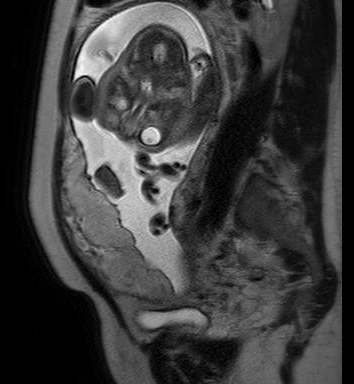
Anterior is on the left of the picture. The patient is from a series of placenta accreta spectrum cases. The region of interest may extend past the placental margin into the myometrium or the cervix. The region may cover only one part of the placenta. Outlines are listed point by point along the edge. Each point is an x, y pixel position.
Sagittal MRI of the gravid uterus, single-shot fast spin echo.
Region of interest for placenta accreta: outline 68,124 80,143 82,169 94,190 114,210 122,228 133,234 147,270 165,276 177,299 160,303 109,287 72,242 59,203 61,145.
The region takes up about 6% of the picture's area.